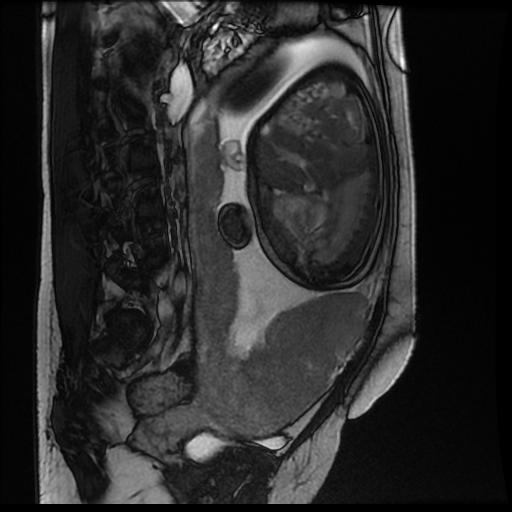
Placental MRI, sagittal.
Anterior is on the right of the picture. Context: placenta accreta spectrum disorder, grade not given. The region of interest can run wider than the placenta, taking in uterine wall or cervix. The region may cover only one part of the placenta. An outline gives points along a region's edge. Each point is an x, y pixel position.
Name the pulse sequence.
BTFE (balanced gradient echo).
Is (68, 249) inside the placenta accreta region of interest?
No.
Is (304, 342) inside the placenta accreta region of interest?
Yes, it lies within the region.
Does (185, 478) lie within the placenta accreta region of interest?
No, it is outside.
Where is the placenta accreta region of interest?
Placenta accreta region of interest: outline 211,102 194,104 181,129 190,350 204,418 241,437 272,436 326,391 353,349 369,304 356,293 325,294 277,318 248,357 231,353 227,323 235,278 216,221 222,162.